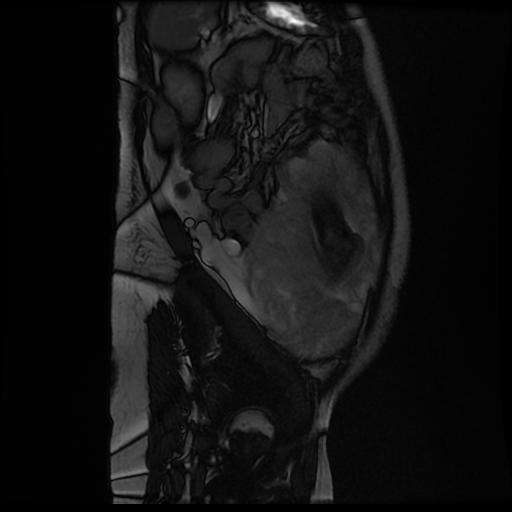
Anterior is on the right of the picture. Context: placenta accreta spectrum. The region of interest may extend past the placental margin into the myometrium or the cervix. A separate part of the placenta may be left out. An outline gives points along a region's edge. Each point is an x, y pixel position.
Sagittal MRI of the gravid uterus, BTFE (balanced gradient echo), slices from one side toward the other.
Image 1: placenta accreta region of interest, outline 284,179 250,233 246,267 268,324 291,351 312,360 338,349 358,312 320,284 305,205.
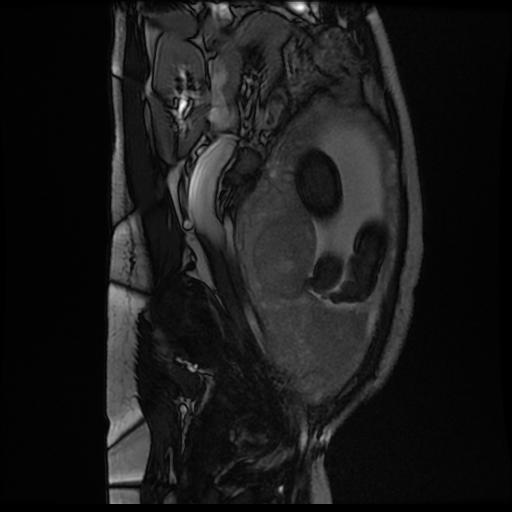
Image 2: region of interest, outline 268,175 250,190 236,219 239,269 281,378 302,395 325,397 346,383 379,303 360,307 311,297 313,226 296,191.
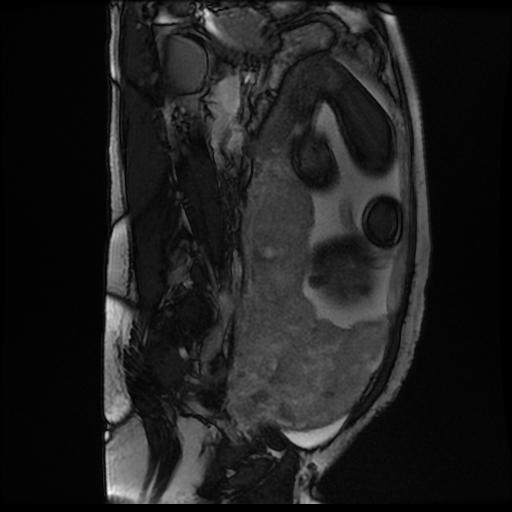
Image 3: region of interest, outline 265,126 243,246 245,286 228,410 243,424 317,430 357,397 385,348 391,314 344,326 319,315 301,284 307,194.
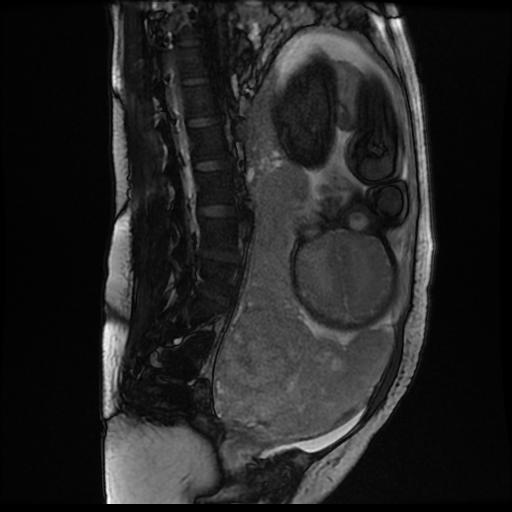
Image 4: region of interest, outline 268,72 247,134 255,209 249,259 236,313 213,364 226,424 245,443 262,448 312,438 354,417 388,357 390,332 369,328 335,346 312,330 294,300 284,260 307,194 306,175 272,137.
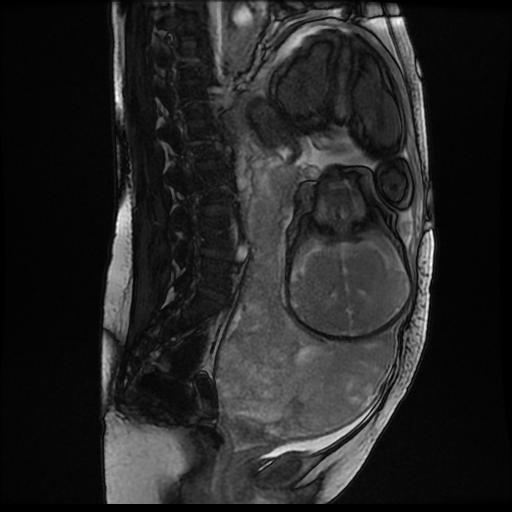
Image 5: region of interest, outline 263,151 249,177 241,283 212,369 223,420 246,444 330,432 361,412 397,355 393,336 337,346 302,333 285,316 279,234 303,167.
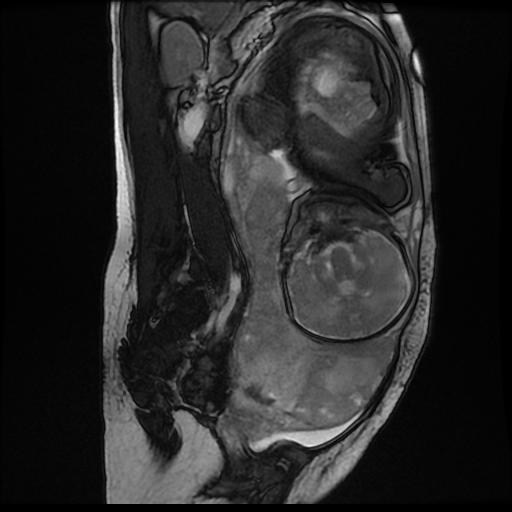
Image 6: region of interest, outline 237,129 226,145 226,186 252,271 252,301 220,424 252,443 277,431 346,422 387,372 396,342 391,336 312,345 286,318 273,265 287,190 278,161.
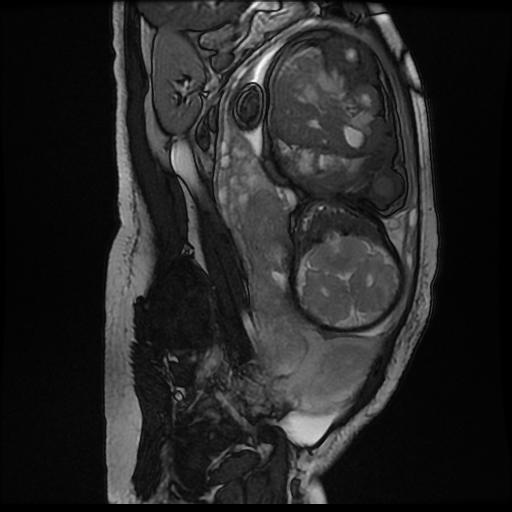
Image 7: region of interest, outline 229,160 217,163 217,199 242,252 253,332 270,375 293,408 320,412 341,404 363,380 383,336 324,340 293,320 277,195 260,174.
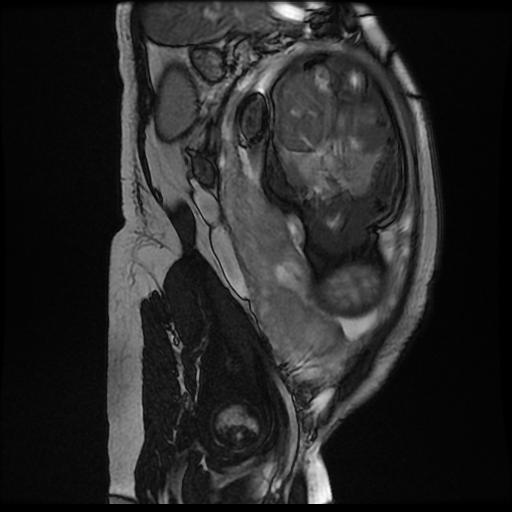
Image 8: region of interest, outline 224,145 218,199 271,343 296,372 331,371 350,357 356,341 335,314 317,308 288,223 241,174.